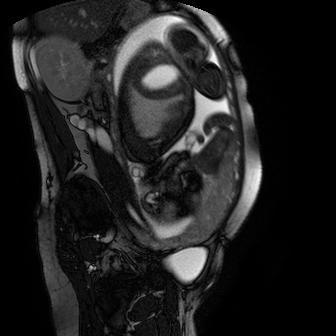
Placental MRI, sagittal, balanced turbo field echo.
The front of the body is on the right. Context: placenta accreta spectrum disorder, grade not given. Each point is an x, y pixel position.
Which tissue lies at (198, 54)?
Fetal limb.
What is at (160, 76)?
Fetal trunk.
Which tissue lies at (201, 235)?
Placenta.
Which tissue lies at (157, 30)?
Amniotic fluid.
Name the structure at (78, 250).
Gluteal muscle.